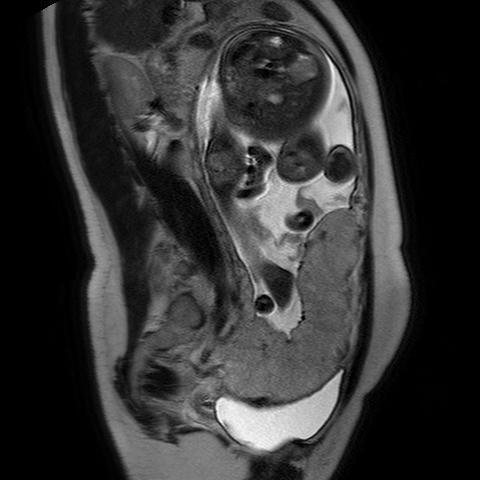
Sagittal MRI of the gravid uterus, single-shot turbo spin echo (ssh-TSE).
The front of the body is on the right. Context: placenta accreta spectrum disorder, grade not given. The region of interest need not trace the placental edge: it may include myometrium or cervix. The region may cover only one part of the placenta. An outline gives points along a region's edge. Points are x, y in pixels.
Position of the placenta accreta region of interest: outline 352,210 327,214 308,236 298,275 304,323 290,342 246,307 217,363 229,394 257,405 282,404 320,386 342,362 363,310 364,221.
Measurements: The region takes up about 7% of the picture's area.